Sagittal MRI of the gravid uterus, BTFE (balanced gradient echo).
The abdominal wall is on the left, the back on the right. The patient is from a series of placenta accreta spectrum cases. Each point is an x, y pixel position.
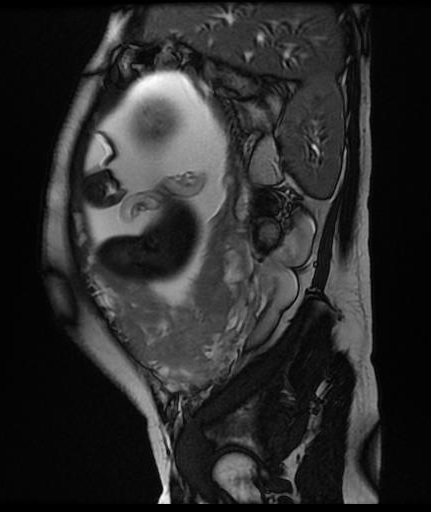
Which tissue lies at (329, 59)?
Maternal liver.
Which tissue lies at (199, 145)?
Amniotic fluid.
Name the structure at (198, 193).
Umbilical cord.
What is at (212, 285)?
Placenta.
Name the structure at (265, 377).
Iliopsoas muscle.